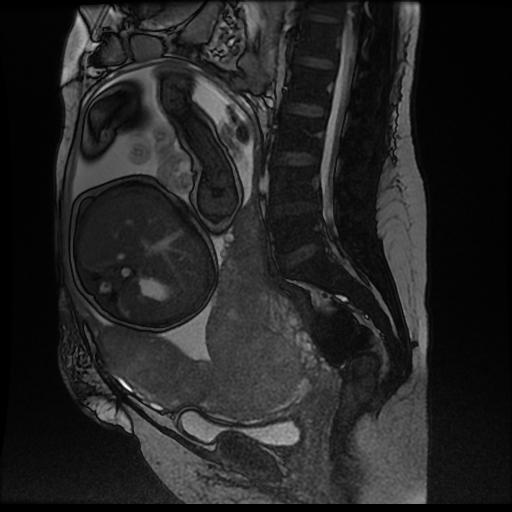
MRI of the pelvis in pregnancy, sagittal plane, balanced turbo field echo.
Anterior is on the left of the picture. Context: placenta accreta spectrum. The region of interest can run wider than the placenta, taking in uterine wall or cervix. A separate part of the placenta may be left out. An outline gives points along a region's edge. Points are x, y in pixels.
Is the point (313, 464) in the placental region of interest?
No, it lies outside the region.
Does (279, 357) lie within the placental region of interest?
Yes.
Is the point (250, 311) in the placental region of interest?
Yes, it lies within the region.
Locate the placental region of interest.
Placental region of interest: outline (254, 198) (279, 285) (341, 379) (339, 411) (327, 424) (301, 427) (292, 420) (246, 427) (187, 407) (161, 414) (96, 357) (99, 334) (119, 326) (160, 335) (188, 358) (213, 362) (207, 340) (213, 298) (232, 224).